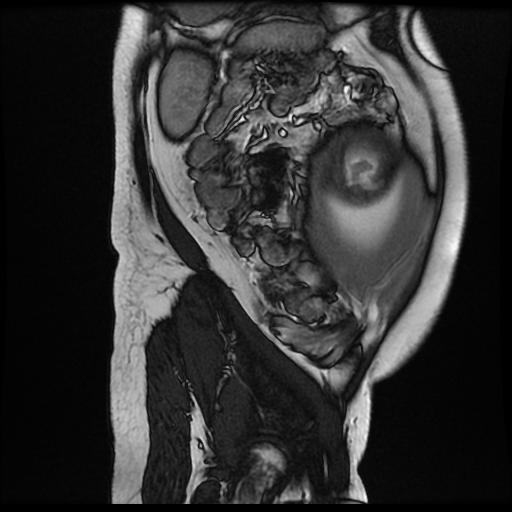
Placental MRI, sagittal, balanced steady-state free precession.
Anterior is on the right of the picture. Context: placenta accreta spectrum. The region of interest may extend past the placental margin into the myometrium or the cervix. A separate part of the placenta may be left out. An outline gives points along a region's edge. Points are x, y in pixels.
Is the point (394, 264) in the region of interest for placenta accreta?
Yes, it lies within the region.
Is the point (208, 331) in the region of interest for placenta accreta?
No.
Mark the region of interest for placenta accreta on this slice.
Region of interest for placenta accreta: outline 413,160 408,164 394,230 382,247 372,250 353,249 346,241 311,173 309,176 308,215 302,233 354,299 386,306 403,293 414,270 434,220 434,201.